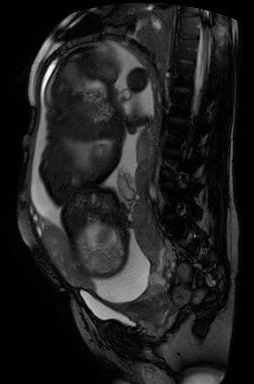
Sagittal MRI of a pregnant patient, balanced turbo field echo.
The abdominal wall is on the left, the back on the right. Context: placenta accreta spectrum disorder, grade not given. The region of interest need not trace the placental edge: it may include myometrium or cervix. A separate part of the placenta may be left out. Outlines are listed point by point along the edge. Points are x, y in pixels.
Position of the placental region of interest: outline 152,125 159,136 148,191 158,226 175,248 167,284 172,314 157,326 137,321 70,284 40,233 43,224 59,229 72,262 101,299 120,303 142,295 149,287 153,263 136,239 133,221 137,142 143,128.
The region takes up about 6% of the picture's area.